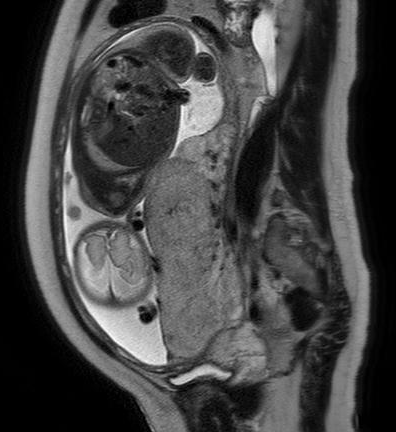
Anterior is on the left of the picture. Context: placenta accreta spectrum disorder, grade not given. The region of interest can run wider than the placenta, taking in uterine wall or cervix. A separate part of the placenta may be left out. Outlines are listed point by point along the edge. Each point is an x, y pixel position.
Sagittal MRI of the gravid uterus, single-shot turbo spin echo (ssh-TSE).
Placental region of interest: outline 222,127 237,131 223,224 243,278 247,311 238,327 219,332 193,368 177,372 170,369 160,274 143,215 150,194 186,142.
The region spans about 55% of the picture's height. At its thickest the region measures about 35% of its long extent.